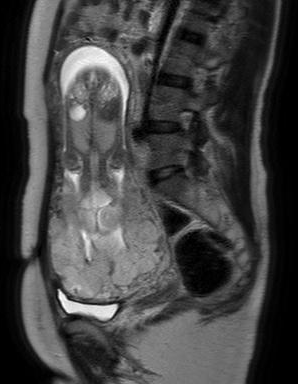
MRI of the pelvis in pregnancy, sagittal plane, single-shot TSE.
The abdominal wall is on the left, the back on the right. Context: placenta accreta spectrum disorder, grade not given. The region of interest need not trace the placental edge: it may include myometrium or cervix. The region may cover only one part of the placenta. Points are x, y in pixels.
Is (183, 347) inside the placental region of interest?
No.
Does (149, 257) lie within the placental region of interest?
Yes, it lies within the region.